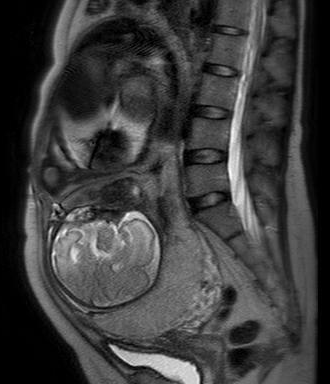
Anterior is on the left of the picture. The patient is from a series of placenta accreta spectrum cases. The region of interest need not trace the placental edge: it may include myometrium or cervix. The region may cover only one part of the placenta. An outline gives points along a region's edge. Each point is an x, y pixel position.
Sagittal MRI of the gravid uterus.
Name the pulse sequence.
Single-shot turbo spin echo.
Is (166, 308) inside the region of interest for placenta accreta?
Yes.
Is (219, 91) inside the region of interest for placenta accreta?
No, it is outside.
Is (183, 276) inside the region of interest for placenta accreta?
Yes, it lies within the region.
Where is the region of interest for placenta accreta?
Region of interest for placenta accreta: outline (173, 156) (186, 212) (217, 261) (218, 302) (206, 324) (191, 333) (197, 338) (214, 337) (221, 344) (221, 361) (209, 365) (107, 338) (82, 325) (77, 313) (94, 317) (117, 311) (158, 284) (165, 263) (162, 179) (165, 162).